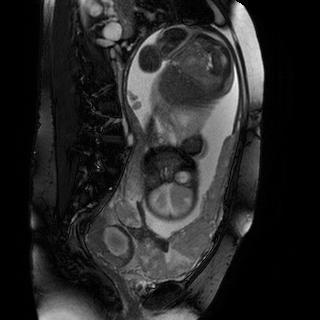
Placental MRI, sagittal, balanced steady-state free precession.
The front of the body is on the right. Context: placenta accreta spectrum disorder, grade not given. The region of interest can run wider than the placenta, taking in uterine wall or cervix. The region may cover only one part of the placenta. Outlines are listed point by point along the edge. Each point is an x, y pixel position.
Position of the placenta accreta region of interest: outline (128, 107) (136, 136) (134, 149) (112, 195) (92, 224) (89, 249) (125, 276) (132, 273) (154, 279) (178, 275) (189, 271) (211, 244) (235, 136) (226, 139) (201, 218) (162, 239) (149, 231) (141, 215) (139, 164) (143, 138).
The region spans about 55% of the picture's height. It takes up about 9% of the picture's area.